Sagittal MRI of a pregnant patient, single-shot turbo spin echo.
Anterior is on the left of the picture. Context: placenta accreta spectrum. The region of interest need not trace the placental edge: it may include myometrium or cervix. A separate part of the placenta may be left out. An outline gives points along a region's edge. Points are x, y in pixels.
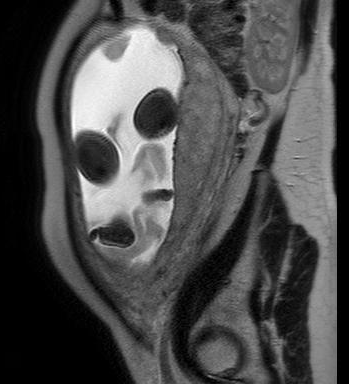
The region of interest for placenta accreta spans about 75% of the picture's height. It takes up about 10% of the picture's area.
Region of interest for placenta accreta: outline 176,21 235,96 237,128 217,202 189,268 168,297 148,310 131,308 96,279 94,250 134,271 150,266 167,237 176,198 174,139 187,77.